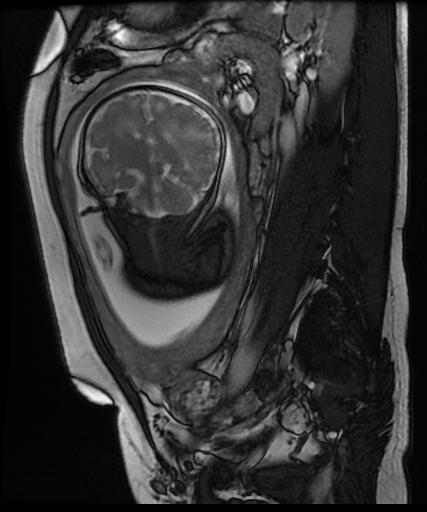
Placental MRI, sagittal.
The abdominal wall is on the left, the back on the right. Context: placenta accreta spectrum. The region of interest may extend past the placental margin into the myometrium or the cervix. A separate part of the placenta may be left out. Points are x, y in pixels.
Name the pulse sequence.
Balanced turbo field echo.
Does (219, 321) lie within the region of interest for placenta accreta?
Yes, it lies within the region.
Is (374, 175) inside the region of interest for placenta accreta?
No, it is outside.